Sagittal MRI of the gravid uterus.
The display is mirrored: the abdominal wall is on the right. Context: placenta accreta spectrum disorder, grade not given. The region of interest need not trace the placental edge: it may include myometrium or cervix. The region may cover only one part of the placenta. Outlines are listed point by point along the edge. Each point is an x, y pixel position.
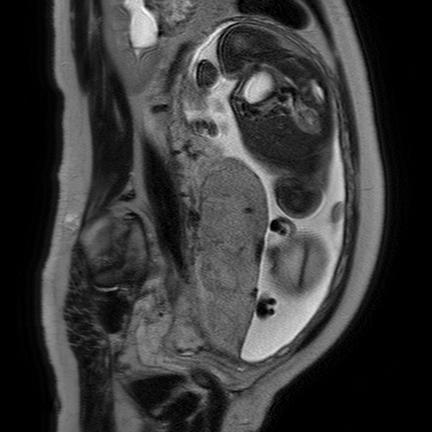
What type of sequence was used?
Single-shot fast spin echo.
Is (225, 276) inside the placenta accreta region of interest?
Yes, it lies within the region.
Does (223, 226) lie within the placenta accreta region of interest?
Yes.
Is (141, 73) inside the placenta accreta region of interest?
No, it lies outside the region.
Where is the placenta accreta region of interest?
Placenta accreta region of interest: outline 228,159 174,165 184,214 188,299 197,332 215,352 240,360 267,215 250,171.